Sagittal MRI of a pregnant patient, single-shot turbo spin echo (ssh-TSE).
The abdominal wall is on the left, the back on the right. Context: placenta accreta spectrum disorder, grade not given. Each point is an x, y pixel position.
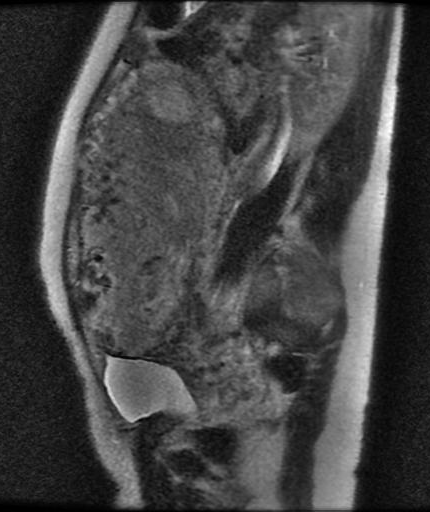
Placenta: (160, 139).
Paraspinal muscle: (325, 222).
Gluteal muscle: (305, 420) and (262, 464).
Pubic bone: (148, 435).